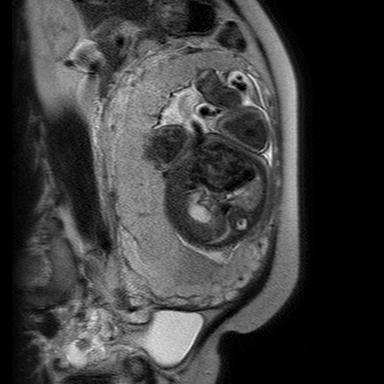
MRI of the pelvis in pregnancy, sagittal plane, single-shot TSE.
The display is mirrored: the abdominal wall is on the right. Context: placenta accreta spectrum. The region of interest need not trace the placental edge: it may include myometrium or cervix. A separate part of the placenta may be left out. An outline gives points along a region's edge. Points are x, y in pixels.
The region of interest for placenta accreta fills about 12% of the picture. It spans about 70% of the picture's height.
Region of interest for placenta accreta: outline 189,40 150,51 124,73 106,105 104,147 117,255 138,300 152,309 209,309 238,294 219,264 178,242 161,210 161,177 143,147 161,100 177,84 189,80 197,69 242,61 223,49.